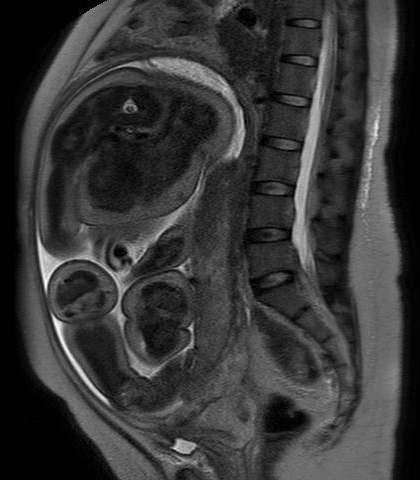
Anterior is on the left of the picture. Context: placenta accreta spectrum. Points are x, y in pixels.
Sagittal MRI of a pregnant patient, single-shot fast spin echo.
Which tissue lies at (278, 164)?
Maternal vertebral body.
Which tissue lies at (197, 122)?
Fetal trunk.
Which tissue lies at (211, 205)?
Placenta.
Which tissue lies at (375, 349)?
Subcutaneous fat.
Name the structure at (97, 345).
Fetal limb.